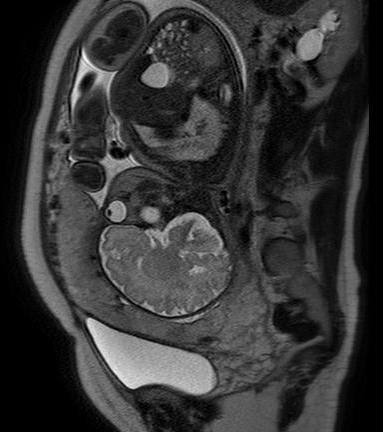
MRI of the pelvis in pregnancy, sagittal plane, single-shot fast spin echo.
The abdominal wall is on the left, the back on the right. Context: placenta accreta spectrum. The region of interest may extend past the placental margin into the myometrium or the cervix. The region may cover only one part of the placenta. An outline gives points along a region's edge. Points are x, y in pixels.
Region of interest for placenta accreta: outline (67, 160) (70, 181) (96, 207) (91, 254) (101, 281) (121, 305) (172, 323) (199, 322) (229, 294) (240, 259) (247, 257) (266, 305) (264, 326) (255, 340) (237, 351) (169, 344) (136, 337) (76, 306) (59, 287) (45, 226) (46, 188).
Measurements: The region fills about 7% of the picture.